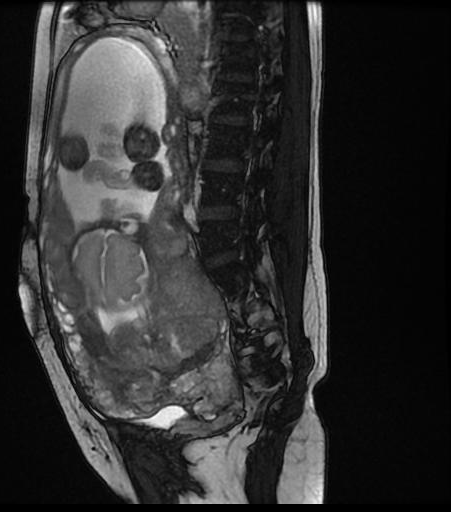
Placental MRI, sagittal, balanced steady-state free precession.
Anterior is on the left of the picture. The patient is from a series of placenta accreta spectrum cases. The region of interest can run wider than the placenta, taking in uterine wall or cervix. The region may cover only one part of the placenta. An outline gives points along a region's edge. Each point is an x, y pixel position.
Position of the region of interest for placenta accreta: outline 54,176 75,238 73,280 104,333 150,317 145,237 161,197 176,190 182,219 227,313 242,384 235,406 200,418 180,405 123,418 89,404 66,355 41,259 46,188.
The region fills about 11% of the picture. From top to bottom the region covers roughly 45% of the picture.